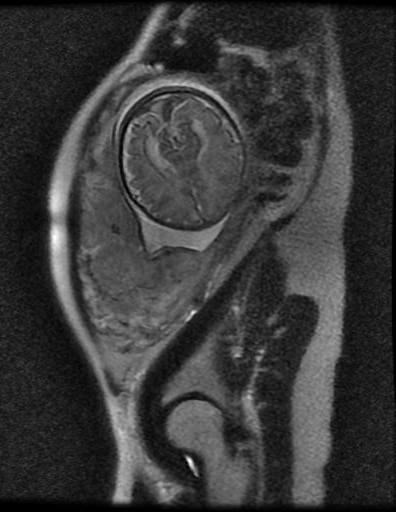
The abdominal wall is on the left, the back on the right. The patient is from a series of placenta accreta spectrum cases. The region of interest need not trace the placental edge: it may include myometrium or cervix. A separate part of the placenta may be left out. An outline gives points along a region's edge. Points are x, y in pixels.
MRI of the pelvis in pregnancy, sagittal plane, single-shot turbo spin echo.
The placenta accreta region of interest is at most about 40% as thick as it is long.
{"placenta accreta region of interest": "outline 116,100 112,162 141,245 147,253 215,250 221,259 199,309 157,347 139,354 121,353 99,338 76,267 80,169 97,120"}